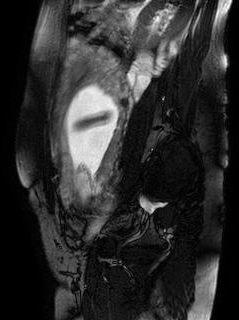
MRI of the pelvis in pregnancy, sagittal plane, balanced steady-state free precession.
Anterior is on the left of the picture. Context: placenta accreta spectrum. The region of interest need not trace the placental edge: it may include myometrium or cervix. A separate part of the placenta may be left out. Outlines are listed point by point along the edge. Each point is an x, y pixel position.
The region of interest for placenta accreta takes up about 3% of the picture's area. From top to bottom the region covers roughly 25% of the picture.
Region of interest for placenta accreta: outline 59,125 67,142 73,172 76,173 80,167 84,167 93,182 98,172 110,167 110,175 102,191 79,206 73,205 70,200 68,207 63,204 53,152 53,143.